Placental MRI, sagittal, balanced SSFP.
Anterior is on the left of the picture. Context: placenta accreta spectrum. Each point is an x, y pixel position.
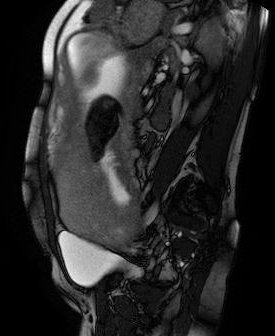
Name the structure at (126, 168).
Placenta.
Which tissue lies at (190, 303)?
Gluteal muscle.
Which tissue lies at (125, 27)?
Maternal bowel.
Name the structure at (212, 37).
Maternal kidney.
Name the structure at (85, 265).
Maternal bladder.